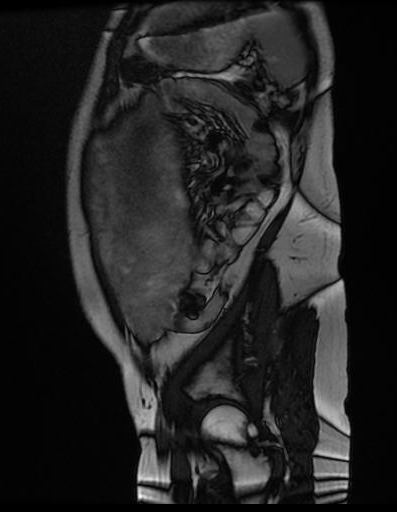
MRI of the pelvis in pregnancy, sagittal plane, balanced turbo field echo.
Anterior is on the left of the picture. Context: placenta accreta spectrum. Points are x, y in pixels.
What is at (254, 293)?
Iliopsoas muscle.
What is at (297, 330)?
Gluteal muscle.
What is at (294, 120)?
Maternal kidney.
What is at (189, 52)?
Maternal liver.
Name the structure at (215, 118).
Maternal bowel.